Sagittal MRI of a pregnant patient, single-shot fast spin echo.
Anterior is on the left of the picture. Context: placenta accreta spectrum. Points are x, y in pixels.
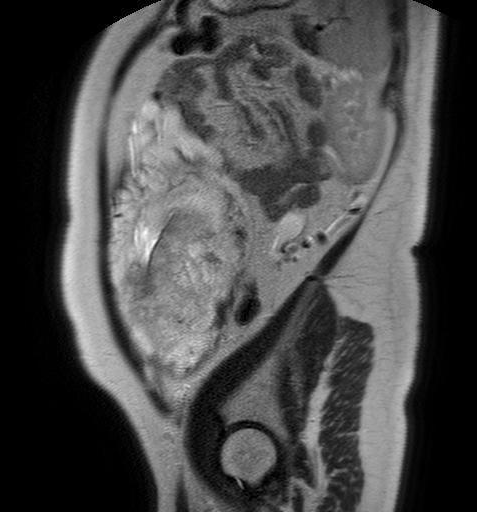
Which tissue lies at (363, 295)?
Subcutaneous fat.
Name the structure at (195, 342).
Placenta.
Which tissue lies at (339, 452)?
Gluteal muscle.
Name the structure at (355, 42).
Maternal liver.
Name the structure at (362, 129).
Maternal kidney.